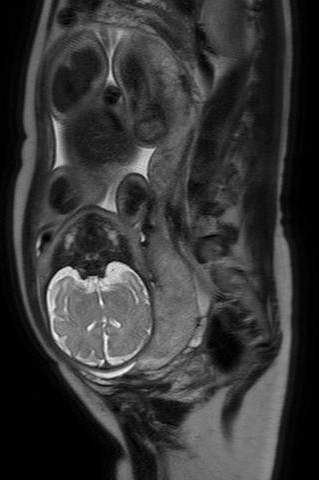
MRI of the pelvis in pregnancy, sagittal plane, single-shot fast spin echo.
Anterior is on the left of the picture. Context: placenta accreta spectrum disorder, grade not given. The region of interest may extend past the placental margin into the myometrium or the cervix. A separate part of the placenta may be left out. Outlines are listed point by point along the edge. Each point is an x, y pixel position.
- At its thickest the placenta accreta region of interest measures about 15% of its long extent.
Position of the placenta accreta region of interest: outline 147,30 152,30 178,59 192,92 190,138 166,218 175,246 208,288 209,309 201,338 175,374 145,383 123,383 156,331 156,291 148,252 148,234 155,216 150,166 174,121 167,94 151,64.